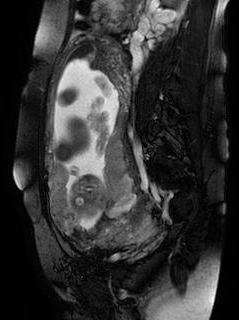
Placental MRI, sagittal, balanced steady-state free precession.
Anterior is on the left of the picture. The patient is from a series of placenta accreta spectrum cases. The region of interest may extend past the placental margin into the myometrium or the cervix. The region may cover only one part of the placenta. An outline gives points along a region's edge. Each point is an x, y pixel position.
The placenta accreta region of interest takes up about 9% of the picture's area. It spans about 45% of the picture's height.
Placenta accreta region of interest: outline 123,108 127,108 126,133 141,190 154,209 160,232 145,245 118,249 95,246 83,254 66,242 54,225 48,203 46,155 66,168 66,206 73,210 80,227 92,229 108,206 105,153.